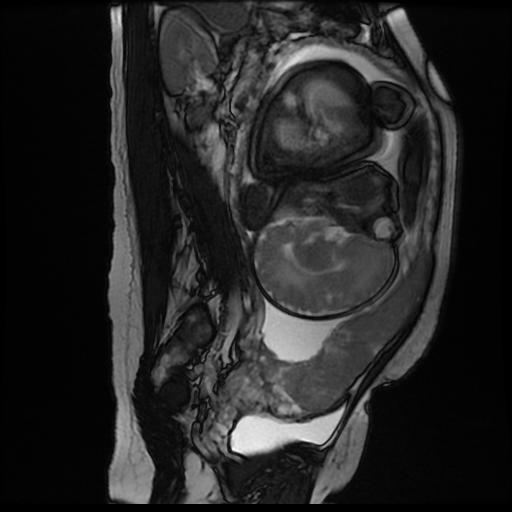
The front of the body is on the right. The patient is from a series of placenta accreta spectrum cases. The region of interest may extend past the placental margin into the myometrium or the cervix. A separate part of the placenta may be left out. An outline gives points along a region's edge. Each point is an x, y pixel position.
Placental MRI, sagittal, BTFE (balanced gradient echo).
From top to bottom the region of interest for placenta accreta covers roughly 35% of the picture.
Position of the region of interest for placenta accreta: outline (424, 248) (390, 296) (372, 314) (346, 322) (331, 332) (322, 347) (303, 363) (276, 361) (257, 333) (243, 337) (247, 358) (217, 390) (214, 401) (216, 430) (228, 428) (240, 411) (256, 413) (263, 409) (299, 421) (325, 413) (339, 401) (363, 369) (405, 324) (421, 297) (428, 271).